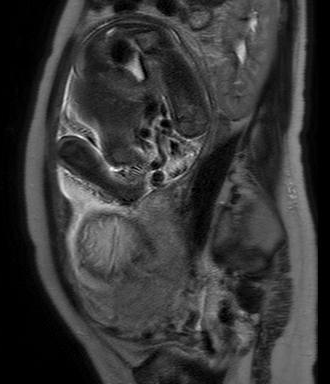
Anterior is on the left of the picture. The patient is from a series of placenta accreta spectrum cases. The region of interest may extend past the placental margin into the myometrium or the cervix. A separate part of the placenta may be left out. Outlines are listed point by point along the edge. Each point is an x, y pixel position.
MRI of the pelvis in pregnancy, sagittal plane.
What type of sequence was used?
Single-shot fast spin echo.
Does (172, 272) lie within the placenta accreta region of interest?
Yes, it lies within the region.
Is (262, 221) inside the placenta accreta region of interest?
No, it is outside.
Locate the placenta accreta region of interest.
Placenta accreta region of interest: outline (161, 192) (173, 193) (197, 279) (184, 313) (168, 328) (115, 331) (93, 317) (79, 298) (76, 283) (111, 290) (129, 283) (151, 264) (155, 245) (142, 224) (142, 211).